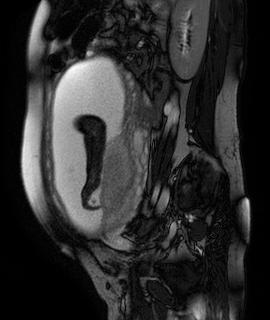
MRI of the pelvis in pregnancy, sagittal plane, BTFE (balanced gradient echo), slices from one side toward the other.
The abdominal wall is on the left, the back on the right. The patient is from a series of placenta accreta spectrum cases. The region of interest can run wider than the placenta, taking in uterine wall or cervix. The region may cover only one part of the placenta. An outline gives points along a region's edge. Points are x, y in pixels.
Image 1: placental region of interest, outline 134,130 146,132 150,145 148,177 142,204 133,221 120,234 99,238 104,218 102,191 109,143.
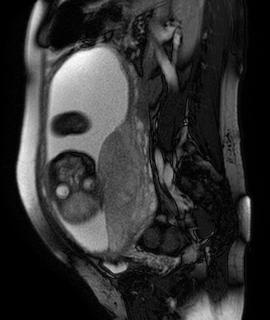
Image 2: region of interest, outline 148,126 159,209 130,248 117,259 103,258 109,252 100,163 105,142 121,127.
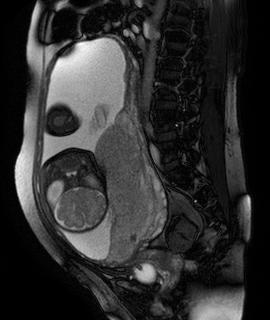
Image 3: region of interest, outline 133,109 140,109 165,196 166,220 139,257 127,265 112,266 98,263 110,251 116,211 109,176 98,159 96,145 107,127.
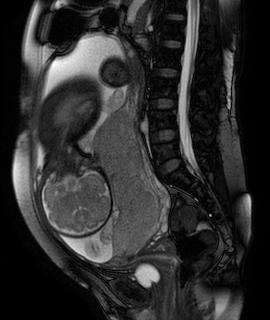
Image 4: region of interest, outline 118,113 137,118 155,174 168,193 165,233 176,252 175,262 164,267 149,260 123,268 100,263 114,255 113,225 120,219 121,208 108,170 95,156 95,136.
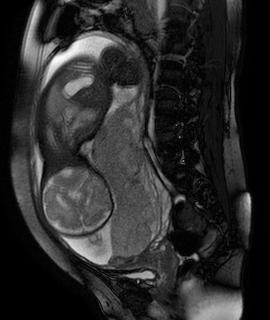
Image 5: region of interest, outline 142,99 147,100 142,134 146,155 171,200 171,221 163,243 173,250 177,264 167,269 117,271 102,267 113,255 118,196 93,159 94,143 118,110.
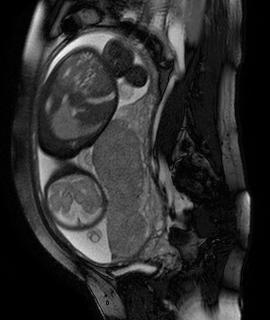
Image 6: region of interest, outline 139,105 156,106 149,162 166,216 163,234 148,254 115,267 107,219 110,195 93,155 98,136 121,108.
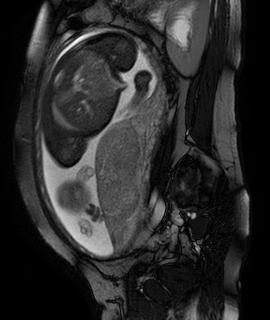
Image 7: region of interest, outline 159,120 163,122 143,219 129,251 115,255 97,190 100,141 121,122 145,124.
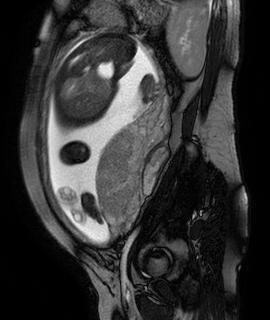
Image 8: region of interest, outline 137,126 165,138 151,149 141,175 144,200 134,223 126,234 115,239 100,206 98,167 106,145 122,131.